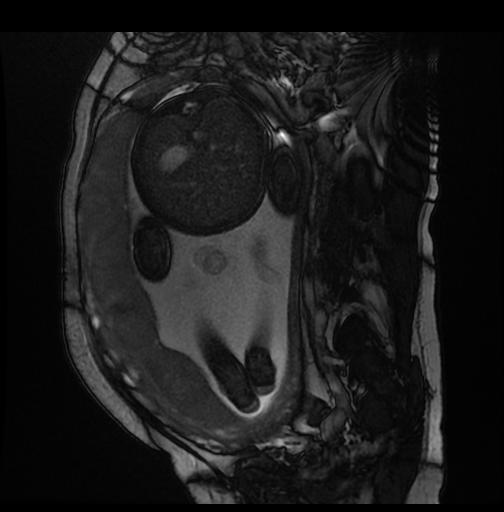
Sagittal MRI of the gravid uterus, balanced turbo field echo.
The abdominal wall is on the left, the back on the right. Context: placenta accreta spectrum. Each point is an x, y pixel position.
Umbilical cord: (201, 265).
Maternal bowel: (340, 290).
Placenta: (135, 304).
Amniotic fluid: (236, 305).
Gluteal muscle: (393, 471).